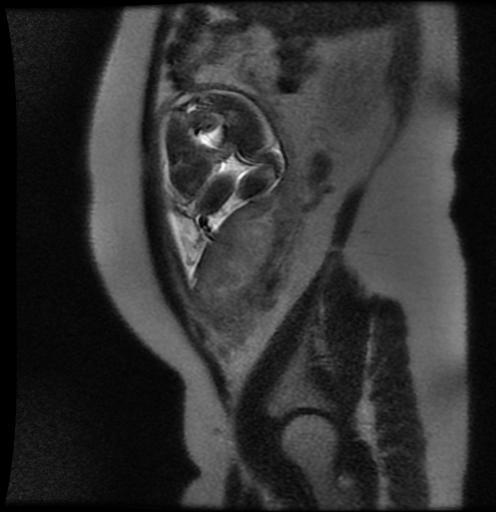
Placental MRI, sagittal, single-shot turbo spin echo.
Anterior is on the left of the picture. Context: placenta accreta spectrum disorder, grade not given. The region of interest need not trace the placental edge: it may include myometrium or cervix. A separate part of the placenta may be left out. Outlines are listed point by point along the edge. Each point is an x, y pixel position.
The placental region of interest takes up about 3% of the picture's area. From top to bottom the region covers roughly 30% of the picture.
Position of the placental region of interest: outline 300,182 279,263 244,326 208,321 192,292 209,246 239,210.